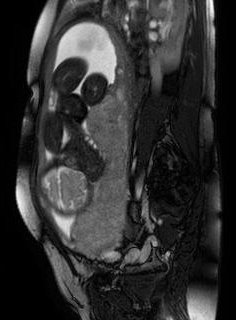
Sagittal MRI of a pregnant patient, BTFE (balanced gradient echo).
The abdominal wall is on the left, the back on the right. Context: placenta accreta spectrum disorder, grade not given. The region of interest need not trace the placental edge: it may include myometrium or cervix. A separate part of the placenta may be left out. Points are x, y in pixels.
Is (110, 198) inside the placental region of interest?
Yes, it lies within the region.
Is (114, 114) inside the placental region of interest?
Yes.
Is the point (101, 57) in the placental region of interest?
No, it lies outside the region.